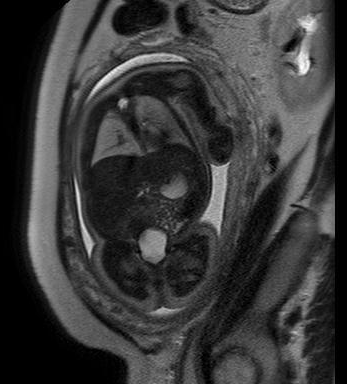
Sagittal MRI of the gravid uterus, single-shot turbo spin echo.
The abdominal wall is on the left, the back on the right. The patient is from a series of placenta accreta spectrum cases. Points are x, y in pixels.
{"maternal bowel": "(125, 23)", "maternal kidney": "(306, 85)", "fetal trunk": "(147, 139) and (157, 209)", "fetal limb": "(195, 245)", "iliopsoas muscle": "(272, 292)"}